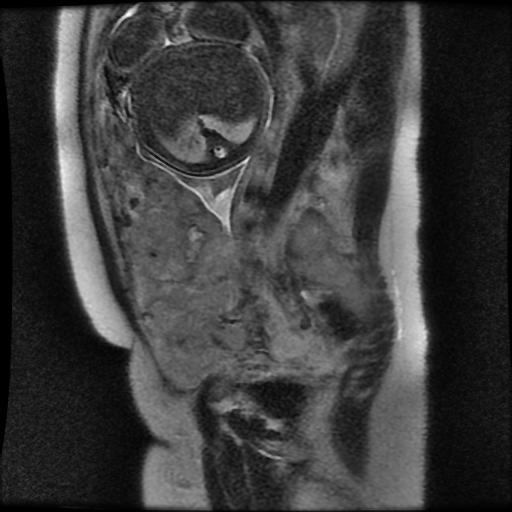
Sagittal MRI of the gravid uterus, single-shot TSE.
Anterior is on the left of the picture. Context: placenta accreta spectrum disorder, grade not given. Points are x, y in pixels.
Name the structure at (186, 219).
Placenta.
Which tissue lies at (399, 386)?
Subcutaneous fat.
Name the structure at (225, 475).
Hip or thigh muscle.